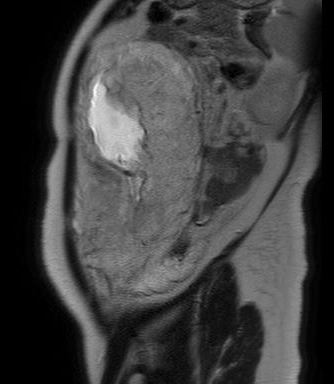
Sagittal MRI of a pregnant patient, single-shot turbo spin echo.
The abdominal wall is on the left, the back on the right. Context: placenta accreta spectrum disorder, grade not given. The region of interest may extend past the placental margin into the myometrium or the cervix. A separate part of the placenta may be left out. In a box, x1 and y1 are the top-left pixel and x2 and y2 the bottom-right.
From top to bottom the placental region of interest covers roughly 65% of the picture. At its thickest the region measures about 35% of its long extent.
Placental region of interest: box x1=72 y1=41 x2=203 y2=283.